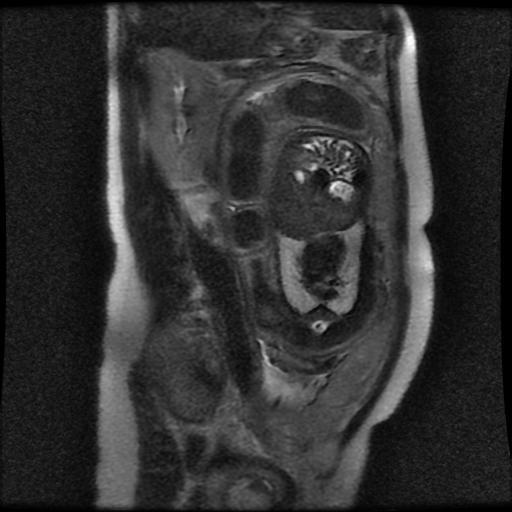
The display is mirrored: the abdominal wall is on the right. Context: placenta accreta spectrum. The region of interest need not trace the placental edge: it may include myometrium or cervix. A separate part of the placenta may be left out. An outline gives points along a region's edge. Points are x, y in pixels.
Placental MRI, sagittal, single-shot turbo spin echo (ssh-TSE).
Position of the placental region of interest: outline 373,102 380,137 377,219 383,234 385,292 363,346 315,405 293,415 260,411 270,437 284,450 303,451 325,442 357,412 380,374 391,337 395,179 382,114.
The region is at most about 10% as thick as it is long.